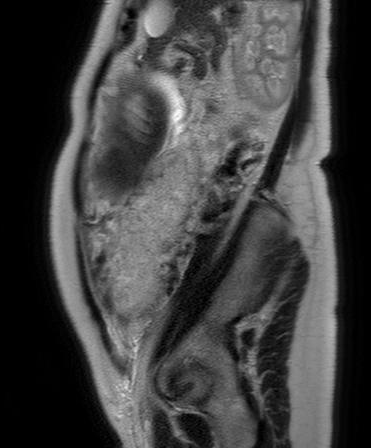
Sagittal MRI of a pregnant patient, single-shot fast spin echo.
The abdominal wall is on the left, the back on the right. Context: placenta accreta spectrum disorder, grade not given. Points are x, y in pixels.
Fetal trunk: (152, 25).
Placenta: (173, 160) and (165, 277).
Iliopsoas muscle: (206, 273).
Gluteal muscle: (289, 298) and (273, 347).
Hip bone: (214, 321).
Femoral head: (209, 380).
Subcutaneous fat: (306, 381).